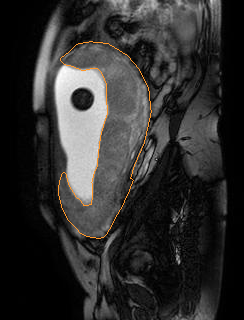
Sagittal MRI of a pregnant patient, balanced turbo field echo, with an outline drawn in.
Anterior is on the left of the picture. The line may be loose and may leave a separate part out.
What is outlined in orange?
The region of interest for placenta accreta. It takes up about 10% of the picture's area.